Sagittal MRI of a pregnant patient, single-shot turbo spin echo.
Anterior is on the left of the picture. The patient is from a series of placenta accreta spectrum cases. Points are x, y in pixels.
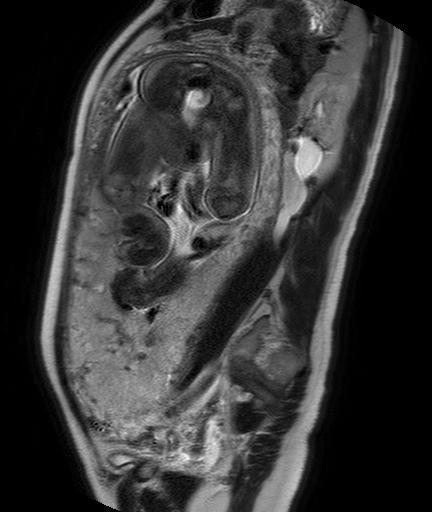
Position of the maternal bowel: (293, 49).
Position of the maternal kidney: (330, 128).
Position of the placenta: (99, 236) and (106, 370).
Position of the iliopsoas muscle: (249, 280).
Position of the paraspinal muscle: (301, 299).
Position of the hip bone: (252, 340).